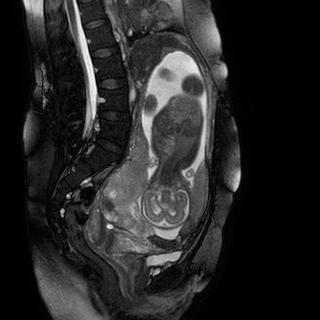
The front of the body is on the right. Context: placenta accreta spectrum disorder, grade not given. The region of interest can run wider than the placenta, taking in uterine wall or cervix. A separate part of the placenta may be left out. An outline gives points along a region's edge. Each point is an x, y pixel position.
Sagittal MRI of a pregnant patient, balanced turbo field echo.
Placental region of interest: outline 140,92 130,118 125,154 101,182 87,224 87,237 103,252 160,254 181,250 191,239 206,205 208,172 202,163 193,183 190,216 176,238 169,241 155,235 141,215 136,198 146,183 148,148 140,123.
- The region fills about 7% of the picture.
- From top to bottom the region covers roughly 50% of the picture.